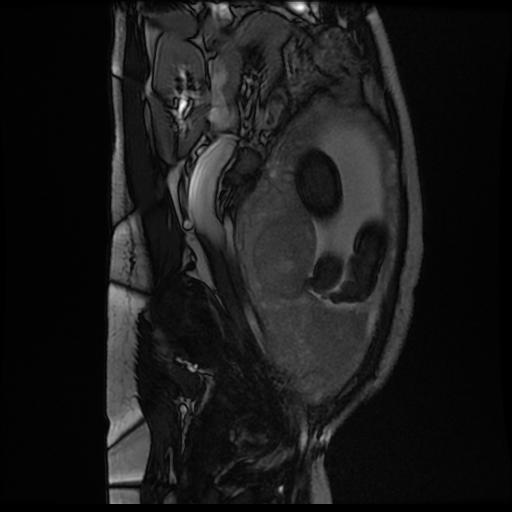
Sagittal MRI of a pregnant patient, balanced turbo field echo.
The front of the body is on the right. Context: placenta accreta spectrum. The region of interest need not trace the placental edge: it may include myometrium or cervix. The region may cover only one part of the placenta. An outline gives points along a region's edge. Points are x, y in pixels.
At its thickest the placental region of interest measures about 40% of its long extent. From top to bottom the region covers roughly 45% of the picture.
Placental region of interest: outline (268, 175) (250, 190) (236, 219) (239, 269) (281, 378) (302, 395) (325, 397) (346, 383) (379, 303) (360, 307) (311, 297) (313, 226) (296, 191).